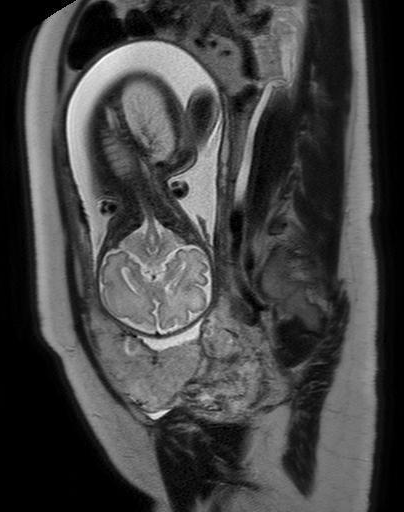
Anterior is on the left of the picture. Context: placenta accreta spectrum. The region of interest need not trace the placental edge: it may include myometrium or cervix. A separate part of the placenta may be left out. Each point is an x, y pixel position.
MRI of the pelvis in pregnancy, sagittal plane, single-shot TSE.
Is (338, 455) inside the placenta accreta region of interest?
No, it lies outside the region.
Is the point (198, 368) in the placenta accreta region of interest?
Yes, it is inside.
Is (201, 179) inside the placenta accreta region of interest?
No, it lies outside the region.